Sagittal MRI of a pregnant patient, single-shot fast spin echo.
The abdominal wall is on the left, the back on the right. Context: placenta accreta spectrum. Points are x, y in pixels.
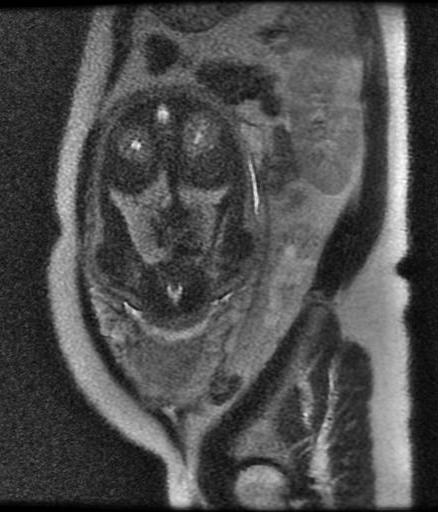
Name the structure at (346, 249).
Paraspinal muscle.
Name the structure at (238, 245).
Fetal limb.
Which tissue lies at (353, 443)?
Gluteal muscle.
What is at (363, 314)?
Subcutaneous fat.
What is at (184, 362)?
Placenta.